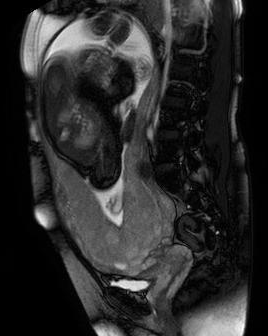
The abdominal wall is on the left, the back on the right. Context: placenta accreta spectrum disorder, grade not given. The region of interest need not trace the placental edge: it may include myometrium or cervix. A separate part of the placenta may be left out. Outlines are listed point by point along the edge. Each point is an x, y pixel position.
Placental MRI, sagittal, balanced steady-state free precession.
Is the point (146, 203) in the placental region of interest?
Yes, it lies within the region.
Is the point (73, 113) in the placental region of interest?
No, it lies outside the region.
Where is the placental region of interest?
Placental region of interest: outline (156, 66) (156, 100) (145, 126) (145, 140) (153, 159) (152, 175) (174, 203) (173, 242) (190, 248) (192, 255) (185, 276) (171, 281) (111, 276) (91, 266) (65, 228) (43, 141) (70, 165) (95, 197) (99, 214) (119, 228) (124, 218) (126, 158) (139, 105).